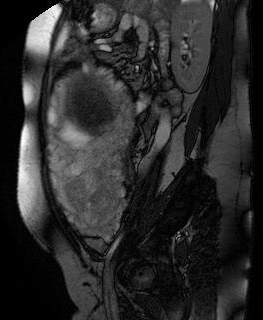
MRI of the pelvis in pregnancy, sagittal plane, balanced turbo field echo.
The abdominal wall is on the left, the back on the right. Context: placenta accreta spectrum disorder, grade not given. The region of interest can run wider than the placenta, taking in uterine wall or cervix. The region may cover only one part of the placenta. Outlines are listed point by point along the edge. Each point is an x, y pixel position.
Position of the placenta accreta region of interest: outline 126,88 134,107 131,138 123,160 126,199 116,235 106,239 81,233 57,201 49,180 47,128 68,148 81,148 101,139 117,118 120,96.
The region takes up about 9% of the picture's area. It is at most about 45% as thick as it is long.